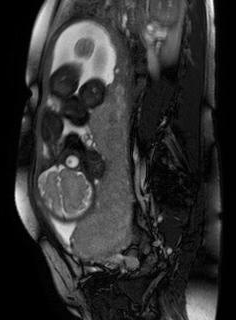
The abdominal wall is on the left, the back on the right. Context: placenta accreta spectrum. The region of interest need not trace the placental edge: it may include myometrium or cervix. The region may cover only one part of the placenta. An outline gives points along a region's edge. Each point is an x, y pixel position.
Placental MRI, sagittal, balanced SSFP.
Position of the placenta accreta region of interest: outline 115,79 127,88 131,104 129,155 135,224 124,249 111,255 80,256 74,250 73,237 94,211 107,169 90,116 104,105 107,88.
- At its thickest the region measures about 25% of its long extent.